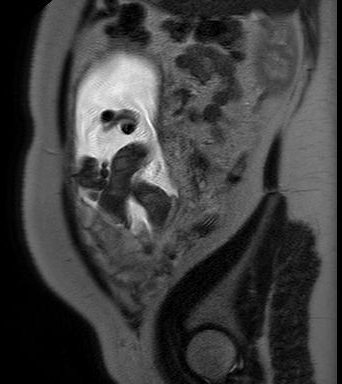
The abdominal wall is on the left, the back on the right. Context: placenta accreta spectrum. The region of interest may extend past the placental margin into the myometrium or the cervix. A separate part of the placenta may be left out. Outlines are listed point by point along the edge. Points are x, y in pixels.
Sagittal MRI of a pregnant patient, single-shot TSE.
The placental region of interest takes up about 5% of the picture's area. From top to bottom the region covers roughly 55% of the picture.
Placental region of interest: outline (172, 75) (177, 110) (194, 159) (194, 217) (176, 252) (157, 274) (121, 277) (84, 240) (73, 216) (72, 190) (101, 220) (139, 247) (151, 252) (168, 239) (180, 214) (179, 188) (162, 136) (163, 89).